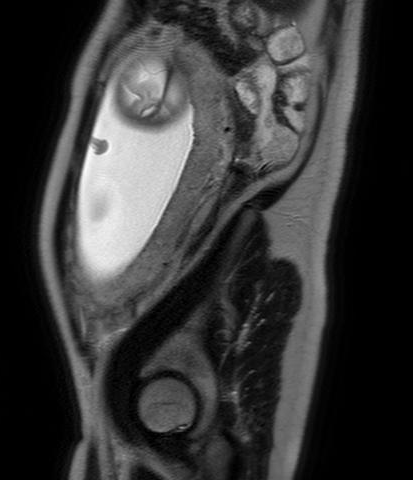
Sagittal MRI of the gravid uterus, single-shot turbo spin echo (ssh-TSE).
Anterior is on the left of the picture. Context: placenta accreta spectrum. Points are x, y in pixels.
Position of the placenta: (204, 167).
Position of the amniotic fluid: (115, 174) and (107, 242).
Position of the myometrium: (118, 287).
Position of the iliopsoas muscle: (151, 331) and (124, 384).
Position of the gluteal muscle: (257, 366).
Position of the femoral head: (164, 408).
Position of the hip bone: (208, 444).